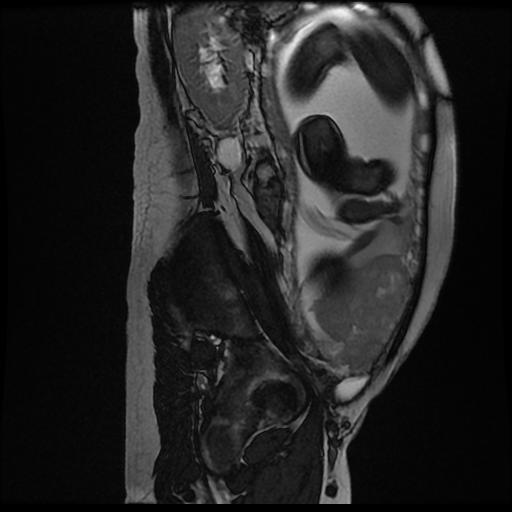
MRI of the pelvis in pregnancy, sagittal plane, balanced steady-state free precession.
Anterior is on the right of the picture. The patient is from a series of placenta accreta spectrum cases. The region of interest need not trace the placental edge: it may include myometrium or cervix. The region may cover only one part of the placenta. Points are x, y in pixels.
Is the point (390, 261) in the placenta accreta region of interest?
Yes.
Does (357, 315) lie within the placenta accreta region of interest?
Yes.
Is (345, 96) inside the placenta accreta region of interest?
No, it is outside.